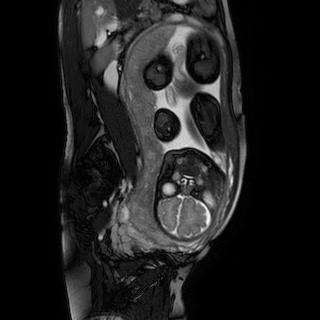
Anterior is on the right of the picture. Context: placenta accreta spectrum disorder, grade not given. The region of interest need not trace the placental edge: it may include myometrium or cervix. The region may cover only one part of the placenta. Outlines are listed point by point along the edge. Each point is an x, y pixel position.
Sagittal MRI of the gravid uterus, two sequences at about the same level.
Image 1, balanced SSFP: placental region of interest, outline (174, 21) (161, 21) (144, 29) (127, 46) (119, 86) (137, 135) (141, 164) (134, 188) (119, 205) (120, 222) (130, 238) (167, 248) (177, 248) (155, 226) (150, 211) (159, 150) (151, 127) (152, 97) (143, 87) (139, 70) (175, 30).
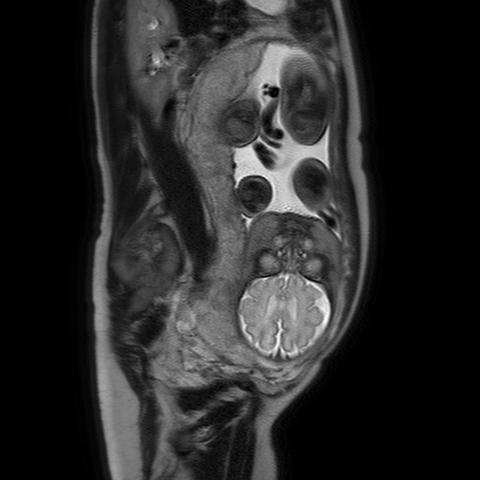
Image 2, single-shot TSE: region of interest, outline (256, 28) (215, 51) (191, 76) (179, 114) (183, 148) (222, 242) (213, 273) (186, 305) (179, 330) (187, 367) (211, 377) (281, 381) (300, 369) (253, 361) (236, 339) (236, 258) (244, 233) (231, 208) (230, 168) (217, 134) (219, 108) (258, 59).